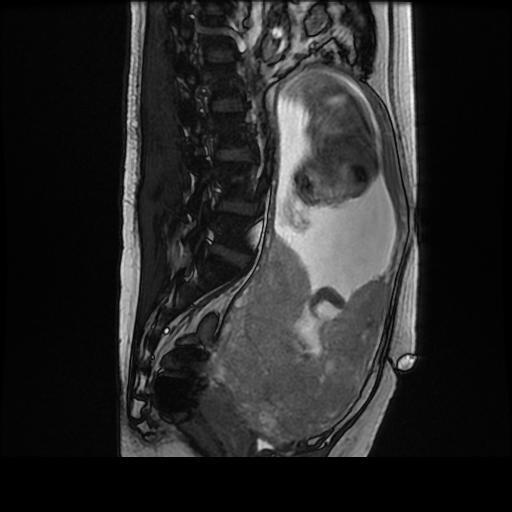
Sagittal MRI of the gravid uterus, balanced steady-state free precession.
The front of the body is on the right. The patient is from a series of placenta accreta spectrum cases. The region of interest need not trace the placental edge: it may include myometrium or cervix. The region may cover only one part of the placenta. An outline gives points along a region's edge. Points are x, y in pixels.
The placenta accreta region of interest is at most about 45% as thick as it is long. From top to bottom the region covers roughly 45% of the picture.
Placenta accreta region of interest: outline 266,229 248,281 229,302 204,401 205,414 234,451 248,450 253,434 283,447 347,414 367,382 387,318 389,283 372,279 326,325 322,349 306,358 291,336 306,280 282,240.